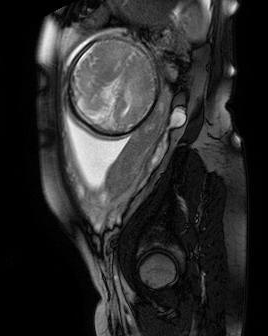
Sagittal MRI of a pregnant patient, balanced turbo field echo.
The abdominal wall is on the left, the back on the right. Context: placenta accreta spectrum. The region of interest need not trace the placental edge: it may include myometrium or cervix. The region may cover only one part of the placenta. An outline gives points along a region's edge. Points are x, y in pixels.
- The placental region of interest is at most about 25% as thick as it is long.
Placental region of interest: outline 165,85 170,99 165,122 152,154 130,196 115,202 109,193 109,167 131,135 149,120 158,107.